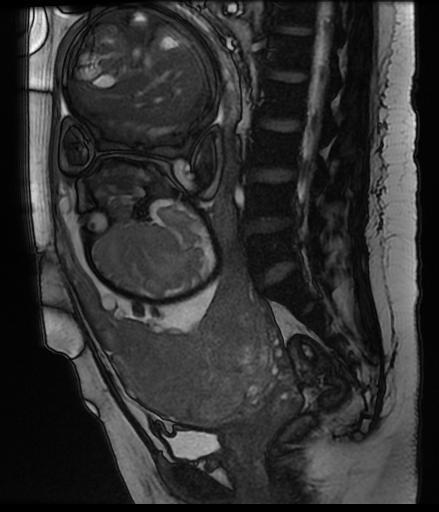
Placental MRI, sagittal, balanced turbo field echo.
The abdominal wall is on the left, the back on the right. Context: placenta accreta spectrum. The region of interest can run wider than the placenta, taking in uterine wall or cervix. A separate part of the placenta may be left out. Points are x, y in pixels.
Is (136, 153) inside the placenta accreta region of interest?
No.
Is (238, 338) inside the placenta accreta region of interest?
Yes, it is inside.